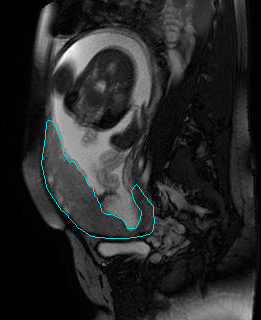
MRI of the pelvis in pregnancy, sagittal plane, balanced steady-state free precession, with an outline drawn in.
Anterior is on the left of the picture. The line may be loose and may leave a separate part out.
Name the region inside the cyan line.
The placenta accreta region of interest. From top to bottom the region covers roughly 35% of the picture.